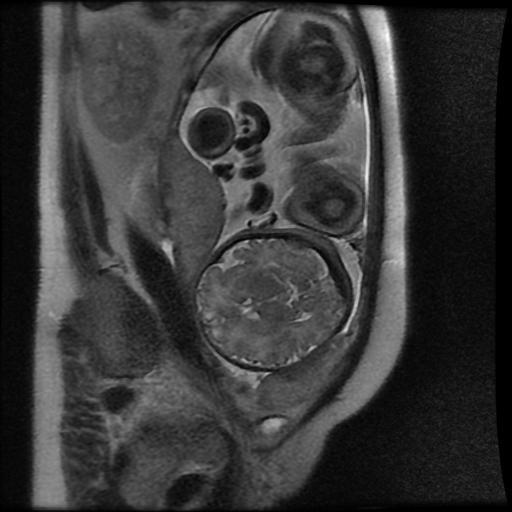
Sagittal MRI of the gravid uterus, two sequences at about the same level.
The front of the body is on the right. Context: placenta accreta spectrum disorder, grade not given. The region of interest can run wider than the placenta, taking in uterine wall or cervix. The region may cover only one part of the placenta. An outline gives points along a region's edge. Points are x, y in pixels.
Image 1, single-shot fast spin echo: region of interest for placenta accreta, outline 173,134 162,150 157,189 169,225 171,261 185,312 219,388 242,411 280,413 325,385 349,334 294,367 272,373 253,391 224,366 202,332 192,299 192,281 219,229 220,187 185,149 182,139.
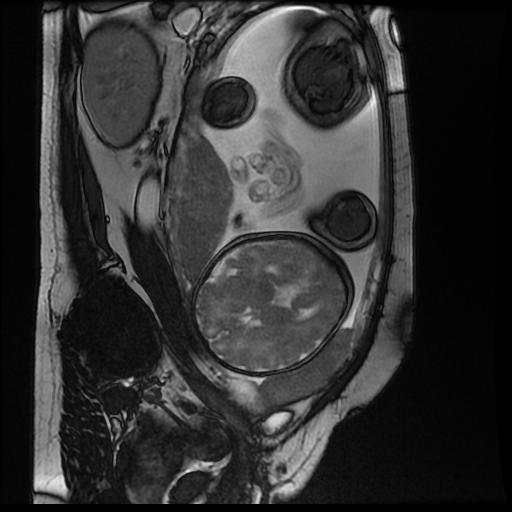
Image 2, balanced SSFP: region of interest, outline 192,119 177,125 168,160 162,231 196,347 214,379 256,414 307,397 333,378 349,329 311,361 254,384 231,375 210,358 195,329 195,293 207,256 230,212 232,186.